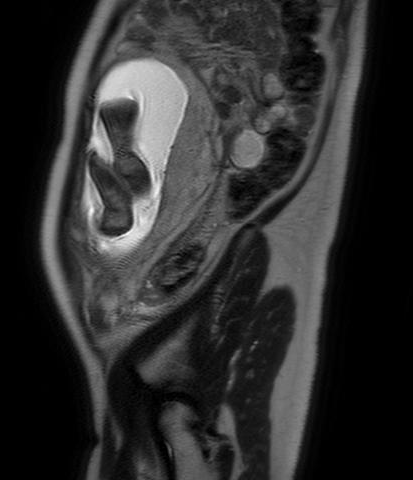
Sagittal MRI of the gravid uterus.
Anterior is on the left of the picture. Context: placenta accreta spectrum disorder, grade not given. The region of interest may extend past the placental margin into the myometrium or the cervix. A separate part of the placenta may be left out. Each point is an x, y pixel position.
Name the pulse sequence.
Single-shot fast spin echo.
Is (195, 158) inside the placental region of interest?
Yes, it is inside.
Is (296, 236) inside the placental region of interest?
No.
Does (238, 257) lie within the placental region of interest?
No, it lies outside the region.